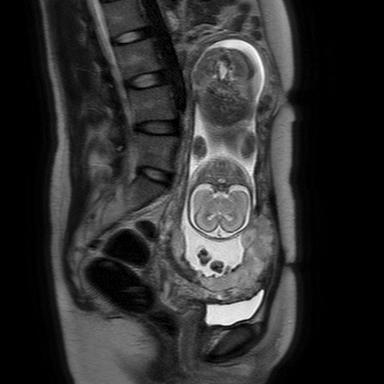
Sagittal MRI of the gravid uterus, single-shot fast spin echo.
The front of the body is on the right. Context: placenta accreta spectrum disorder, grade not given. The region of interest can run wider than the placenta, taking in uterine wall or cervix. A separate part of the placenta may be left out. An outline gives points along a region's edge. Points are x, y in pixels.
From top to bottom the region of interest for placenta accreta covers roughly 40% of the picture.
{"region of interest for placenta accreta": "outline 183,164 174,196 158,226 156,246 145,278 169,306 183,310 194,304 247,299 260,289 272,265 276,239 263,173 257,217 244,233 247,249 242,265 215,278 206,278 198,275 187,263 184,240 177,224 186,189 187,172"}